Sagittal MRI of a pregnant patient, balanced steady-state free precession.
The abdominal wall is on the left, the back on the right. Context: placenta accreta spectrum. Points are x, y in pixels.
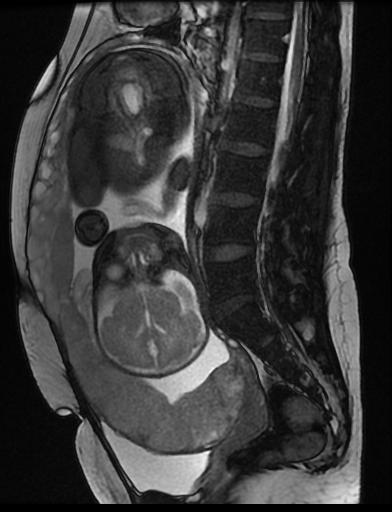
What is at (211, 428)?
Placenta.
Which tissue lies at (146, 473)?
Maternal bladder.
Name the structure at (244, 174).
Maternal vertebral body.
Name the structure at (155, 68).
Fetal trunk.
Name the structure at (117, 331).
Fetal brain.